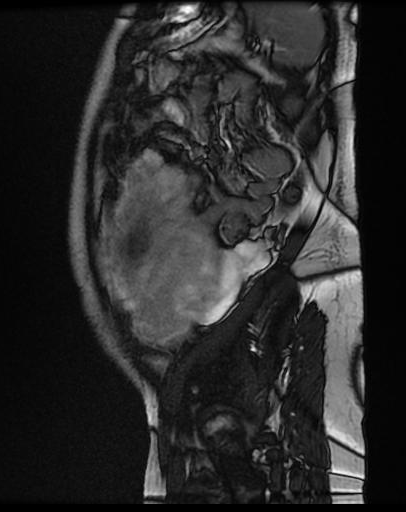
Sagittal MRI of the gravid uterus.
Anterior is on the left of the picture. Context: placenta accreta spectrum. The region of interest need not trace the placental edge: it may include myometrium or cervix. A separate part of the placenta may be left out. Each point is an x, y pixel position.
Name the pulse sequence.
Balanced turbo field echo.
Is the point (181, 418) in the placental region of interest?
No, it is outside.
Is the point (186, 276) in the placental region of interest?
Yes.